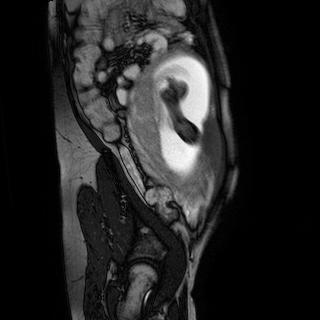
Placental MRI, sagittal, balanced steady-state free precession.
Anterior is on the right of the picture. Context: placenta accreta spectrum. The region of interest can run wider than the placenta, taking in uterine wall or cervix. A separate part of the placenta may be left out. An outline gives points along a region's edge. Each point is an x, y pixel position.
Position of the region of interest for placenta accreta: outline (176, 44) (159, 51) (139, 75) (131, 93) (129, 124) (131, 141) (143, 170) (150, 178) (168, 188) (181, 202) (188, 222) (199, 218) (210, 201) (215, 173) (201, 150) (195, 168) (186, 181) (175, 175) (161, 157) (153, 108) (151, 68) (160, 59) (180, 54) (183, 51).
Measurements: The region fills about 5% of the picture.